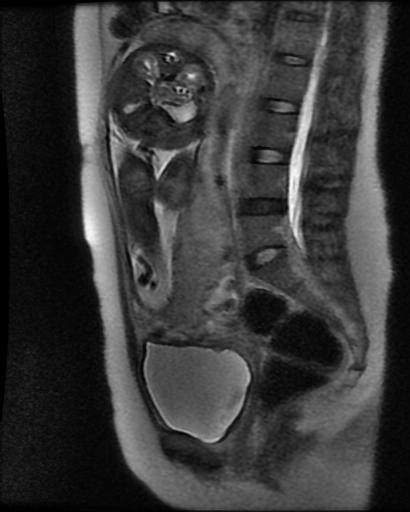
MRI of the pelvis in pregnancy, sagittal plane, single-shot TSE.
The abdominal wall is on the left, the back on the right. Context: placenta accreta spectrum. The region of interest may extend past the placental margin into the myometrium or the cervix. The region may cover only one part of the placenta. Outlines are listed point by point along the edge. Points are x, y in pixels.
Position of the region of interest for placenta accreta: outline (169, 15) (192, 18) (225, 39) (244, 79) (224, 157) (224, 198) (241, 277) (230, 337) (177, 332) (159, 317) (172, 300) (175, 238) (196, 191) (197, 162) (215, 108) (211, 58) (195, 46) (142, 38) (143, 23).
The region takes up about 7% of the picture's area. From top to bottom the region covers roughly 65% of the picture.